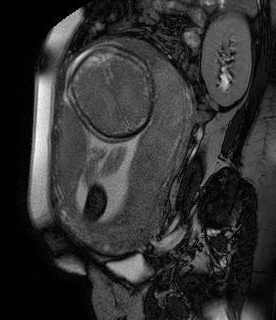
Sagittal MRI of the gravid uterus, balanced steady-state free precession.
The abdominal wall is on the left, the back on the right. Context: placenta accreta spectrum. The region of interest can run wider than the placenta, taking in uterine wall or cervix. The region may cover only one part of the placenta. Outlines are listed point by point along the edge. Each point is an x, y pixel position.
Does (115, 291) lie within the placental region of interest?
No, it lies outside the region.
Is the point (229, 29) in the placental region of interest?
No, it lies outside the region.
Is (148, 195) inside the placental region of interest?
Yes, it lies within the region.
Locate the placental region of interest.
Placental region of interest: outline (132, 38) (150, 42) (177, 67) (190, 89) (194, 117) (185, 158) (172, 182) (168, 210) (157, 237) (141, 250) (108, 255) (79, 242) (53, 213) (52, 136) (63, 103) (79, 125) (84, 142) (84, 159) (75, 181) (76, 209) (92, 224) (118, 216) (127, 206) (129, 172) (135, 152) (154, 120) (158, 100) (148, 58) (120, 41).